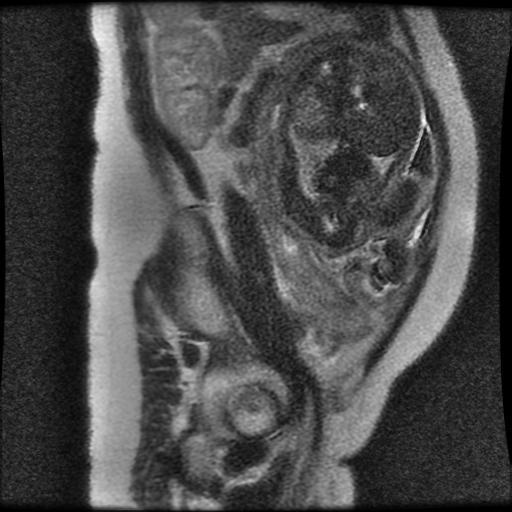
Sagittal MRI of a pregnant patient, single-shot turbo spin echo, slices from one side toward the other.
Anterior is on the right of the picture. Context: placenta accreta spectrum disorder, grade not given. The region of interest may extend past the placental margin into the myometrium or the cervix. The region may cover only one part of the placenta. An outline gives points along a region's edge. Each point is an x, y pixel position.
Image 1: placental region of interest, outline (266, 210) (264, 214) (293, 300) (327, 338) (362, 335) (391, 312) (401, 291) (384, 300) (345, 296).
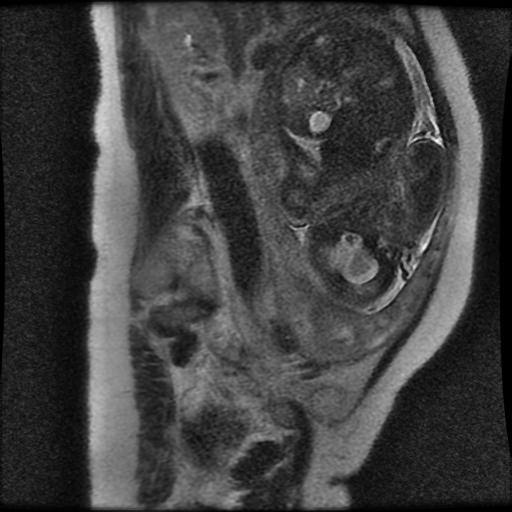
Image 2: region of interest, outline (265, 204) (258, 209) (280, 318) (299, 346) (316, 361) (344, 361) (379, 351) (429, 287) (445, 212) (403, 291) (378, 311) (361, 316) (328, 300) (317, 289) (299, 257) (294, 232).
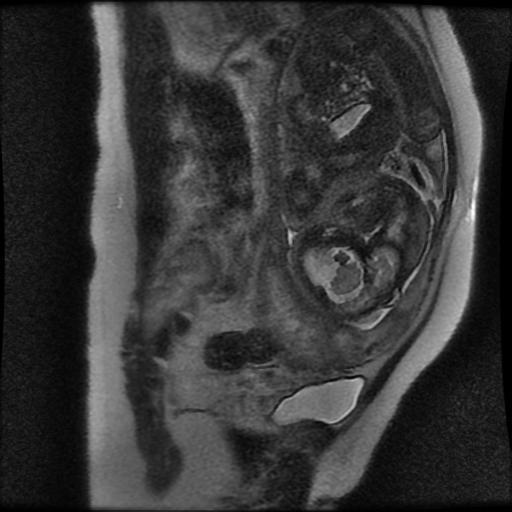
Image 3: region of interest, outline (271, 215) (267, 222) (262, 331) (284, 359) (304, 369) (333, 370) (384, 353) (411, 323) (429, 285) (437, 246) (434, 234) (427, 257) (395, 297) (386, 317) (368, 329) (347, 328) (319, 316) (297, 291) (286, 258) (284, 229) (278, 217).
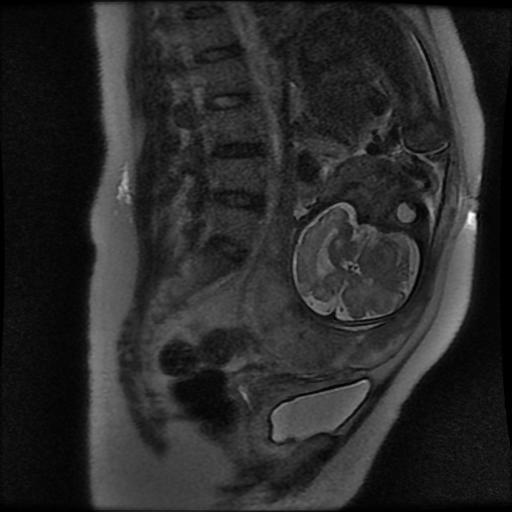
Image 4: region of interest, outline (276, 209) (242, 300) (243, 311) (271, 361) (246, 364) (232, 378) (255, 410) (277, 402) (293, 387) (376, 367) (395, 353) (420, 322) (436, 259) (437, 217) (419, 290) (381, 324) (346, 331) (322, 323) (296, 306) (288, 284) (288, 244).
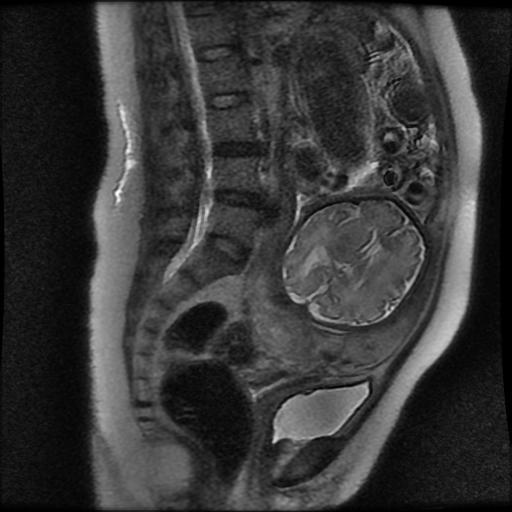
Image 5: region of interest, outline (282, 190) (273, 221) (244, 278) (256, 366) (236, 368) (257, 400) (296, 390) (316, 377) (362, 372) (380, 364) (414, 323) (435, 271) (391, 323) (345, 335) (323, 332) (286, 307) (274, 289) (272, 262) (292, 217) (293, 195).
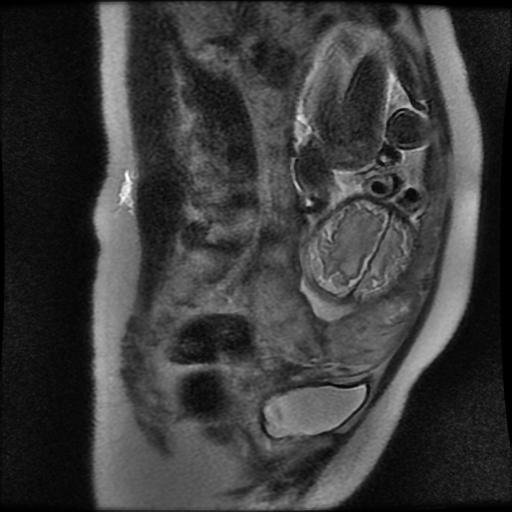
Image 6: region of interest, outline (284, 96) (261, 203) (255, 280) (261, 365) (285, 377) (356, 373) (376, 366) (400, 338) (436, 247) (441, 203) (437, 193) (410, 268) (395, 287) (365, 310) (323, 319) (296, 287) (301, 218) (288, 172).
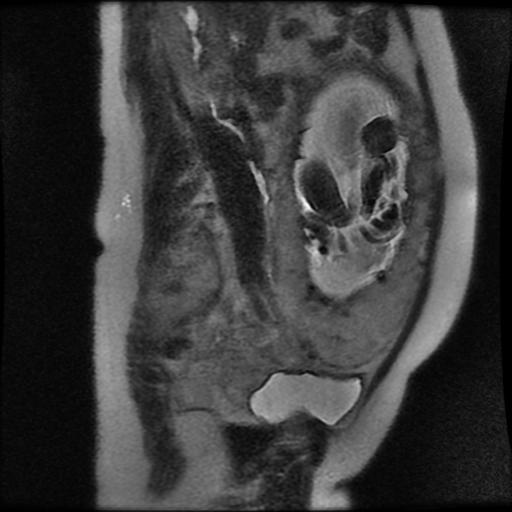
Image 7: region of interest, outline (405, 103) (413, 150) (406, 228) (396, 242) (391, 267) (347, 303) (325, 299) (309, 273) (302, 210) (291, 170) (291, 135) (273, 167) (270, 251) (275, 296) (283, 340) (299, 360) (341, 368) (364, 360) (393, 333) (410, 296) (432, 207) (432, 166) (418, 115).
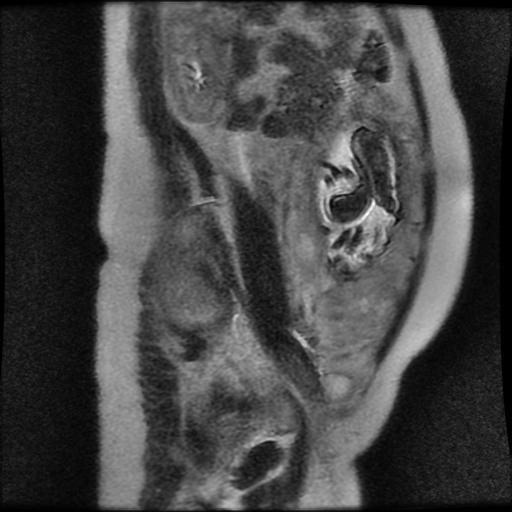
Image 8: region of interest, outline (387, 132) (401, 179) (398, 229) (375, 261) (350, 278) (332, 276) (323, 244) (317, 169) (324, 139) (294, 154) (283, 233) (290, 312) (307, 343) (336, 356) (368, 343) (383, 328) (416, 267) (424, 206) (415, 150).